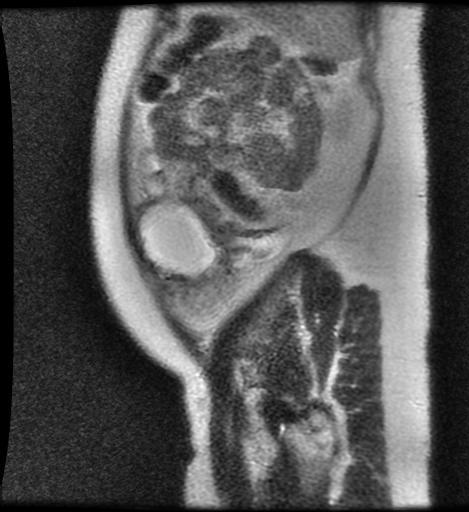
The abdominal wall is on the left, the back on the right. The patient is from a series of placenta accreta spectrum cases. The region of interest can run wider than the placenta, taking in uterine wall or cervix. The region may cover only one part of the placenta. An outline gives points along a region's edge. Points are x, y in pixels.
Placental MRI, sagittal, single-shot turbo spin echo (ssh-TSE).
{"placental region of interest": "outline (219, 251) (226, 257) (231, 294) (209, 309) (180, 306) (162, 275) (174, 272) (193, 277) (203, 272)"}
The region takes up about 1% of the picture's area. It spans about 10% of the picture's height.